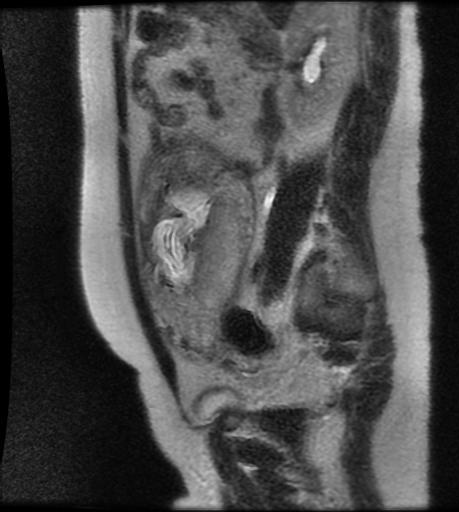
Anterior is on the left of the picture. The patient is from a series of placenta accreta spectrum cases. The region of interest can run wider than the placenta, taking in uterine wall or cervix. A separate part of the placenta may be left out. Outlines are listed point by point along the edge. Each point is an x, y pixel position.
Placental MRI, sagittal, single-shot turbo spin echo, slices from one side toward the other.
Image 1: region of interest for placenta accreta, outline 240,185 250,189 253,228 218,326 216,349 201,365 184,355 162,329 148,303 140,261 144,255 167,286 185,295 195,283 212,208 219,194.
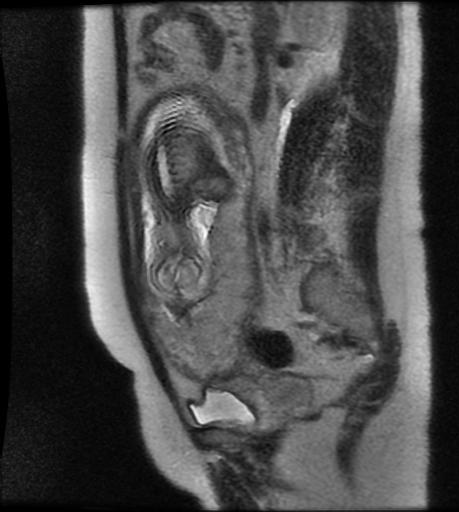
Image 2: region of interest, outline 244,190 249,191 256,305 235,373 208,381 186,374 160,347 143,313 143,290 175,324 183,326 196,319 215,291 211,236 219,207.
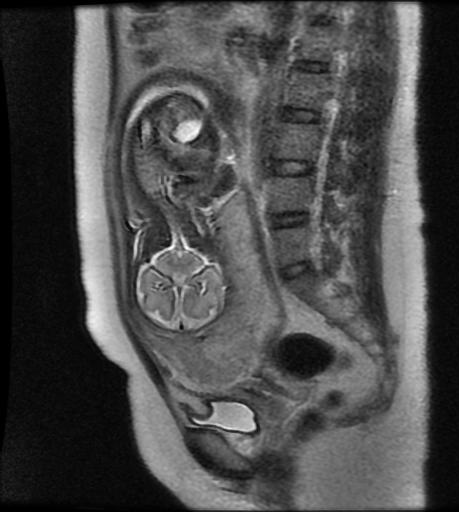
Image 3: region of interest, outline 246,190 282,314 268,362 289,379 314,385 282,421 248,399 196,392 174,380 136,328 131,308 168,336 195,337 218,322 230,307 234,282 217,223 235,194.
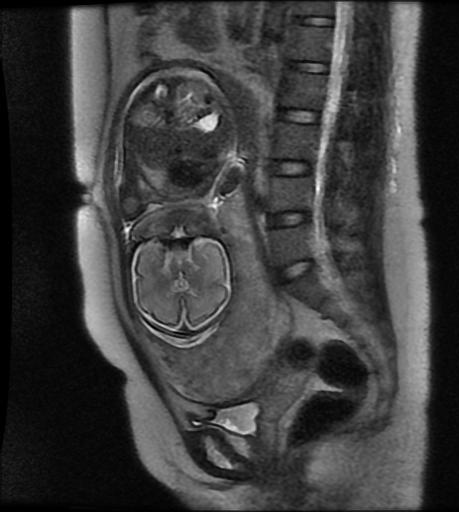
Image 4: region of interest, outline 248,183 259,243 271,279 286,297 290,330 270,370 250,393 221,404 200,403 170,388 153,366 132,320 142,322 157,339 180,350 196,348 214,336 235,301 238,275 220,211 226,200.
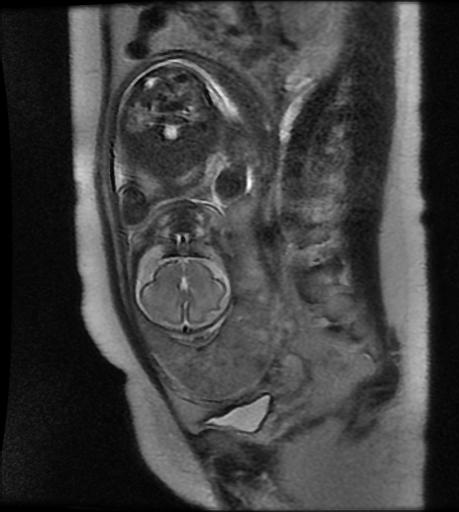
Image 5: region of interest, outline 260,193 256,219 288,324 277,365 256,390 232,404 189,399 169,386 155,364 141,340 138,312 167,337 205,348 231,318 238,295 242,265 229,208.
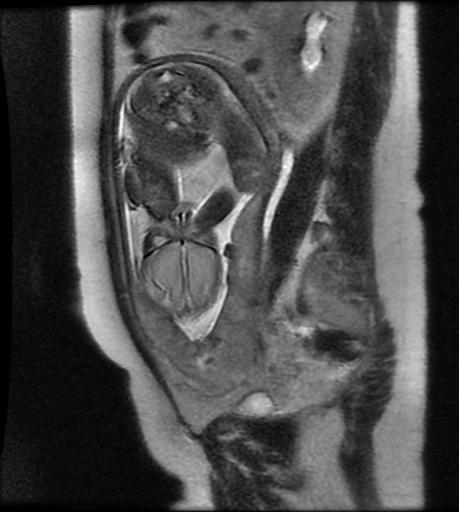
Image 6: region of interest, outline 267,190 260,222 254,364 242,381 218,395 190,388 144,333 133,282 185,339 201,343 215,329 229,301 234,224 250,201.
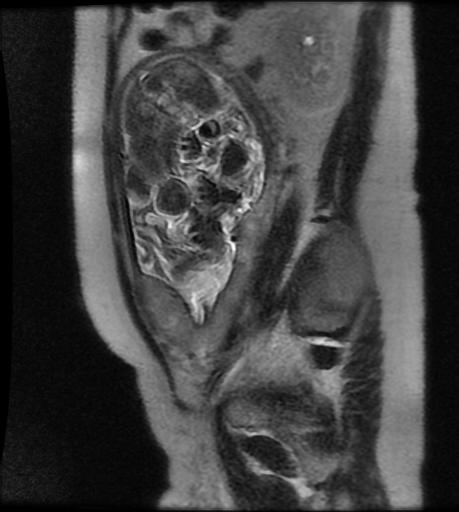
Image 7: region of interest, outline 260,206 271,215 265,250 219,365 206,377 183,371 165,352 140,306 137,276 166,284 179,295 194,326 204,327 236,267 242,217 250,208.